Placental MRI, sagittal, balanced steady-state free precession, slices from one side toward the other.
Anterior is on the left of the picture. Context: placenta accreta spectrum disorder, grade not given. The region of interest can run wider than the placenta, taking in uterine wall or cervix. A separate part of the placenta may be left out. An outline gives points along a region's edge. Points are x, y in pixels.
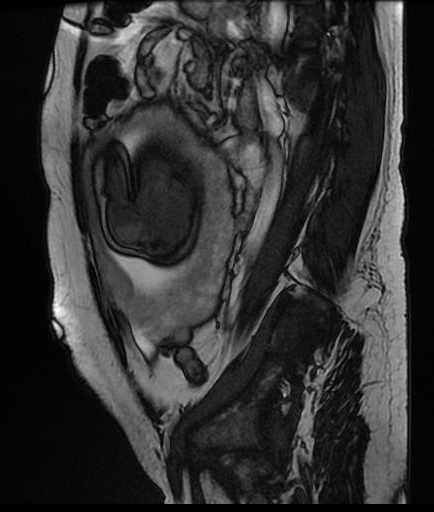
Image 1: placental region of interest, outline 155,105 164,105 174,111 182,123 226,158 233,242 214,313 198,326 152,343 118,305 98,266 81,194 81,176 83,154 91,143 88,180 101,243 129,279 127,292 152,296 179,283 195,264 206,191 199,160 166,131 123,126 135,108.
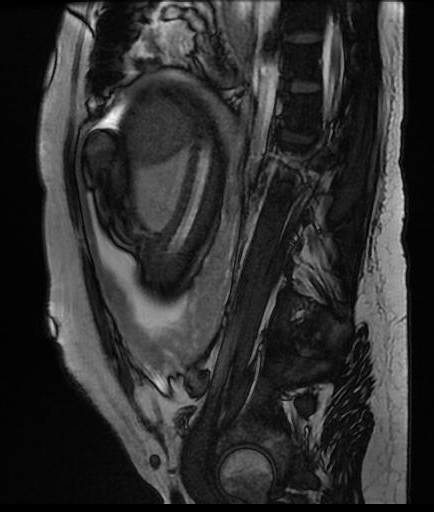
Image 2: region of interest, outline 217,124 234,131 244,143 240,229 229,299 219,332 200,362 181,375 154,376 120,338 104,307 101,267 121,289 134,326 145,337 165,335 183,316 208,266 225,207 230,165.
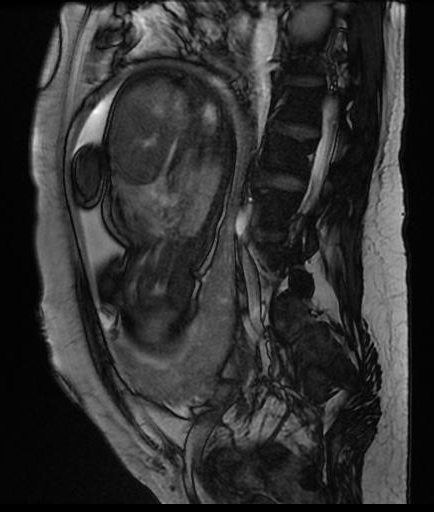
Image 3: region of interest, outline 252,130 234,224 234,341 210,395 194,405 166,405 138,394 120,379 109,341 158,371 169,370 199,342 203,292 230,210 240,144.
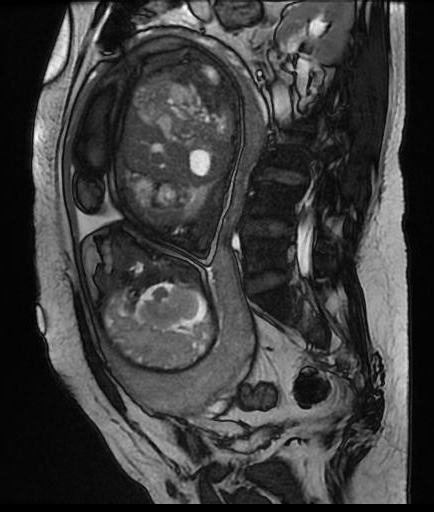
Image 4: region of interest, outline 234,69 247,71 267,103 264,143 250,168 236,228 229,241 244,300 254,321 253,362 236,394 221,412 163,411 149,414 131,400 111,373 101,351 98,332 103,344 118,360 134,370 151,373 180,372 197,366 222,339 223,319 214,283 214,265 221,232 232,205 246,139 246,97.
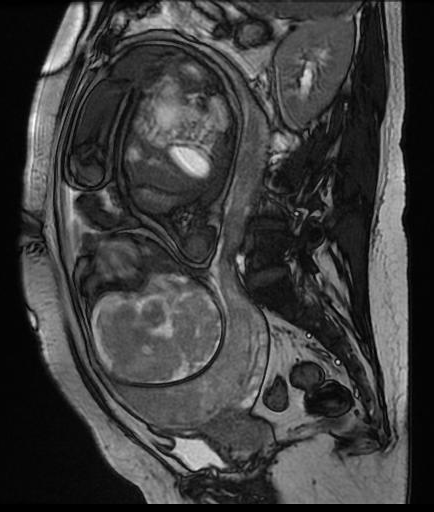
Image 5: region of interest, outline 244,82 265,114 268,134 263,185 245,222 234,270 268,326 267,360 249,415 268,423 272,436 256,447 235,451 213,445 195,427 163,429 134,414 107,391 96,371 119,386 168,388 201,380 217,361 228,337 220,262 244,144.
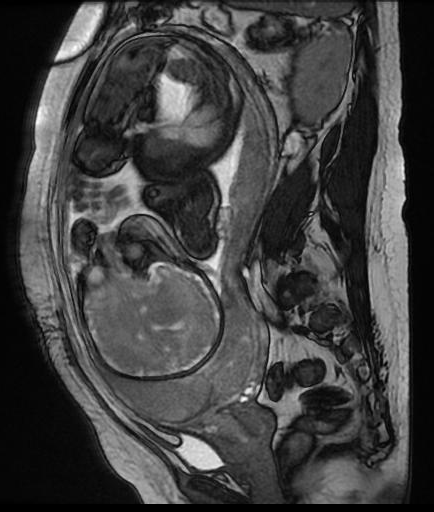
Image 6: region of interest, outline 260,89 274,122 275,163 241,271 251,305 260,313 269,336 264,372 254,398 273,413 273,435 264,458 233,463 185,431 139,417 113,395 95,364 134,380 169,382 201,375 220,354 225,338 223,284 231,192 245,142 243,117 248,98.
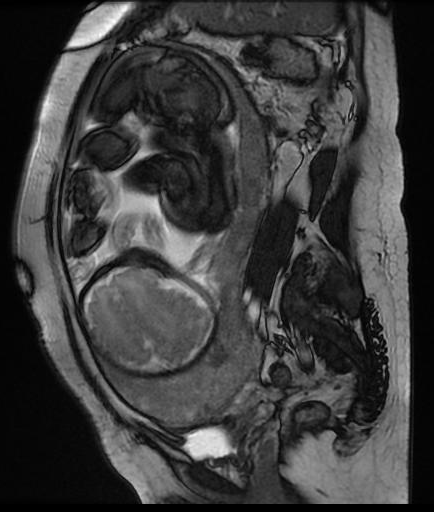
Image 7: region of interest, outline 215,59 233,73 242,86 256,113 267,153 268,199 245,268 242,290 243,302 263,350 256,375 221,416 200,426 176,431 133,411 117,395 95,358 130,377 158,380 195,368 214,351 223,307 223,286 211,269 242,205 243,183 236,100.
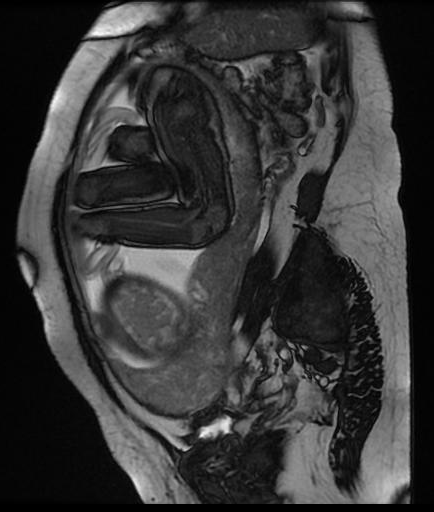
Image 8: region of interest, outline 200,68 221,85 253,129 261,175 259,214 228,322 223,388 198,415 169,415 134,399 113,374 110,361 134,369 158,369 179,354 193,336 188,288 194,269 203,252 231,228 236,214 224,120 219,101.
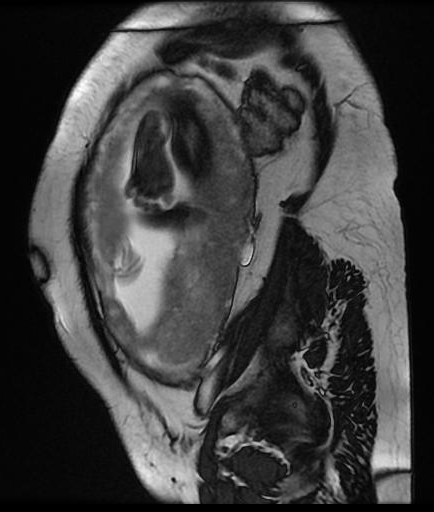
Image 9: region of interest, outline 202,80 210,84 240,124 251,162 253,209 251,235 234,272 232,300 218,340 197,379 184,386 149,373 111,330 79,213 89,170 110,131 116,134 119,156 108,181 120,195 125,212 115,244 110,289 135,337 150,337 157,329 172,262 181,241 199,226 199,194 218,165 218,148 200,98.